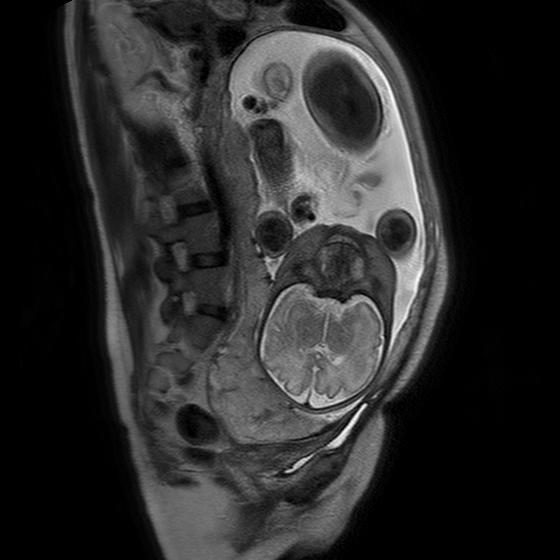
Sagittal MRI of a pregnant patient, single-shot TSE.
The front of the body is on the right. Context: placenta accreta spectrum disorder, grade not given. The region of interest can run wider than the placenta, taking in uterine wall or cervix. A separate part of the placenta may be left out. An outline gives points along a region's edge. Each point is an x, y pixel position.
From top to bottom the region of interest for placenta accreta covers roughly 25% of the picture. At its thickest the region measures about 5% of its long extent.
Position of the region of interest for placenta accreta: outline 432,258 423,276 417,299 413,304 412,314 403,327 384,374 375,390 363,402 376,391 392,371 404,350 415,326 430,281.